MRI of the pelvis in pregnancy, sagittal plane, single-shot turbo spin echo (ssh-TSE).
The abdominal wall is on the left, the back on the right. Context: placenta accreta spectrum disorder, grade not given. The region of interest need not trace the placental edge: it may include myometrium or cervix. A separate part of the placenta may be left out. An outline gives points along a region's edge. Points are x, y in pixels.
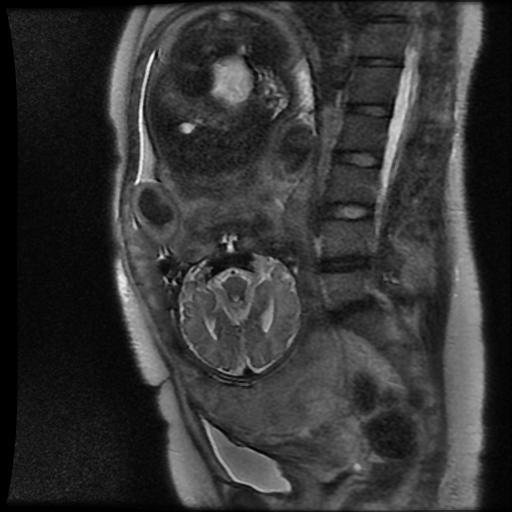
Placental region of interest: outline (313, 163) (311, 228) (346, 370) (348, 406) (357, 438) (357, 454) (349, 464) (323, 470) (310, 459) (269, 455) (242, 443) (202, 409) (147, 307) (132, 270) (126, 232) (127, 212) (158, 259) (193, 369) (215, 383) (262, 383) (282, 369) (304, 328) (306, 307) (286, 238) (284, 208).
The region fills about 8% of the picture.